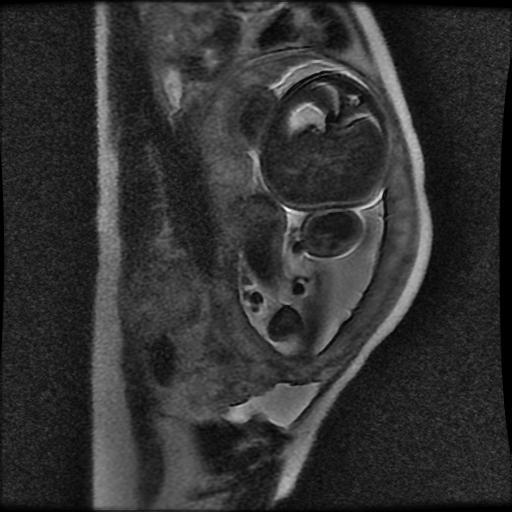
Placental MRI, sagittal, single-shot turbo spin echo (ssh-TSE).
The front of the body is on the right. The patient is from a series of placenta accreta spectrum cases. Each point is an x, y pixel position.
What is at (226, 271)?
Myometrium.
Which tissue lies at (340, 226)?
Fetal trunk.